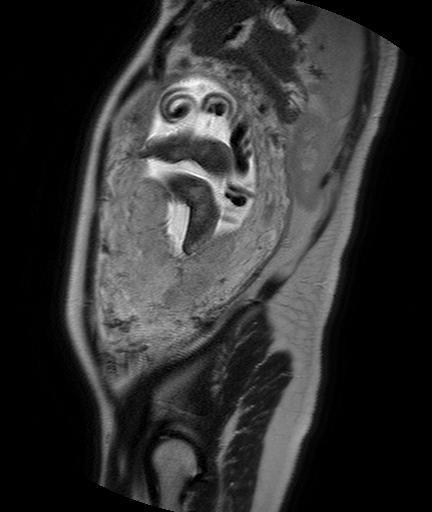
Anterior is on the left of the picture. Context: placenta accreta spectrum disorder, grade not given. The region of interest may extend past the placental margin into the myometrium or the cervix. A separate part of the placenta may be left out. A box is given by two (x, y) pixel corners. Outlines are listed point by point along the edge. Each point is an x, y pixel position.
Sagittal MRI of a pregnant patient, two sequences at about the same level.
Image 1, single-shot turbo spin echo: region of interest for placenta accreta, outline (126, 153) (132, 173) (157, 187) (174, 258) (187, 260) (236, 234) (208, 314) (185, 345) (167, 356) (129, 359) (109, 350) (95, 306) (102, 205).
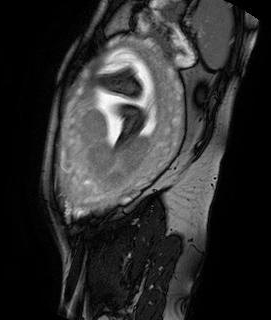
Image 2, BTFE (balanced gradient echo): region of interest, box (59, 110)-(148, 214).